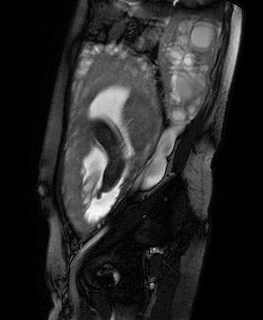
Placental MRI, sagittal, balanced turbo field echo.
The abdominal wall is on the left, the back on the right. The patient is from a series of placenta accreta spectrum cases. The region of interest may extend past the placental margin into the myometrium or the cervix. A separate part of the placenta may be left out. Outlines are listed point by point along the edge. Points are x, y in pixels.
- The placenta accreta region of interest takes up about 6% of the picture's area.
- It spans about 50% of the picture's height.
Position of the placenta accreta region of interest: outline (81, 75) (97, 88) (86, 115) (86, 132) (92, 144) (80, 158) (78, 177) (81, 212) (88, 223) (108, 214) (131, 173) (130, 157) (135, 151) (123, 110) (135, 87) (153, 91) (160, 115) (148, 159) (106, 217) (87, 233) (78, 232) (68, 219) (61, 179) (73, 86).